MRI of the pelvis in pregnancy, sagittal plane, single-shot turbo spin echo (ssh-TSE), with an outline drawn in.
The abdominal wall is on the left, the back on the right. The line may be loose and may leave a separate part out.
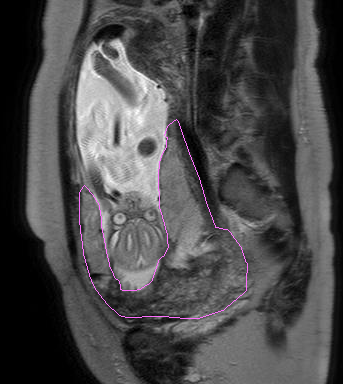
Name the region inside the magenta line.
The placental region of interest. It takes up about 10% of the picture's area. It spans about 50% of the picture's height.